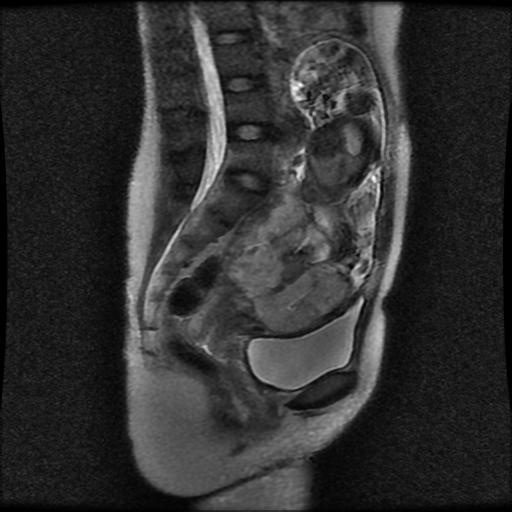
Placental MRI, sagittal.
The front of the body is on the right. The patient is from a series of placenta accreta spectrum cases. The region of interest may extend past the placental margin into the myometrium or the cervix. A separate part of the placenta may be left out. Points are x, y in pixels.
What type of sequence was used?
Single-shot turbo spin echo (ssh-TSE).
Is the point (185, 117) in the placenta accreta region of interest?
No.
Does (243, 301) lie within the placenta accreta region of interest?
Yes, it lies within the region.
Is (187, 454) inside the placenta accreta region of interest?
No.